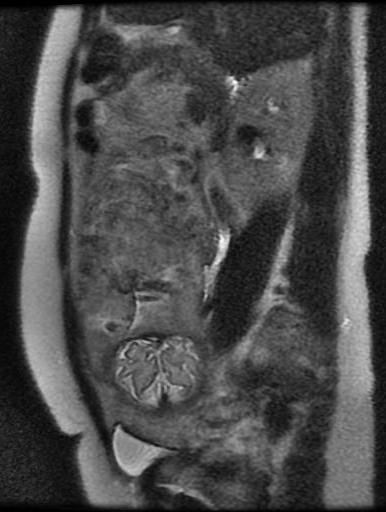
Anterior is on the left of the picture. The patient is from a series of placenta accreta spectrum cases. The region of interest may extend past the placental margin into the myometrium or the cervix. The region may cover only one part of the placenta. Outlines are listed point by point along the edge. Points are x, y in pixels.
Sagittal MRI of the gravid uterus, single-shot fast spin echo.
Placental region of interest: outline (134, 143) (196, 149) (212, 224) (210, 260) (199, 285) (169, 265) (143, 272) (133, 290) (133, 311) (103, 368) (87, 360) (78, 307) (80, 229) (105, 161).
- At its thickest the region measures about 50% of its long extent.